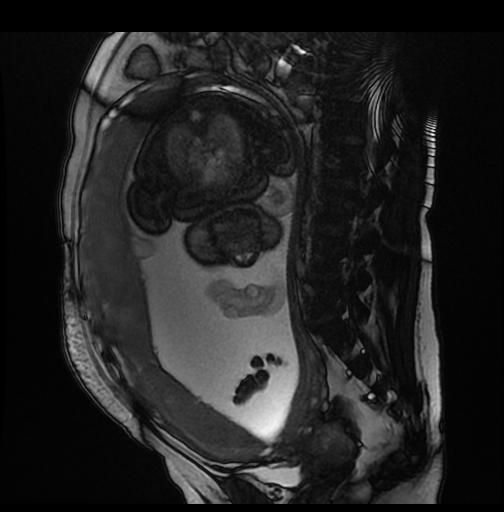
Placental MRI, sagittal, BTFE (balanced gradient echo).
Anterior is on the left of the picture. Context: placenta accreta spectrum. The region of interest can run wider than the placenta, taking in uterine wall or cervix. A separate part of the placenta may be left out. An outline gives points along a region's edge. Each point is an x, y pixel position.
The placental region of interest is at most about 15% as thick as it is long.
{"placental region of interest": "outline 106,115 144,121 148,129 128,163 121,213 137,254 159,365 272,450 256,460 223,462 195,454 156,421 153,405 101,357 87,314 79,252 81,190 93,160 97,130"}